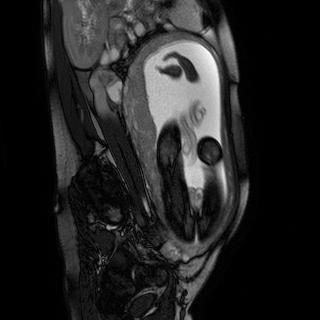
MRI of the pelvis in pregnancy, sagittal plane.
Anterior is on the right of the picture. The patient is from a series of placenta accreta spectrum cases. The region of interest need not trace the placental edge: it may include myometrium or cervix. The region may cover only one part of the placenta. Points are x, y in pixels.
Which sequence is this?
BTFE (balanced gradient echo).
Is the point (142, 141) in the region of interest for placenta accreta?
Yes, it is inside.
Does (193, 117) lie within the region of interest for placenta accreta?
No.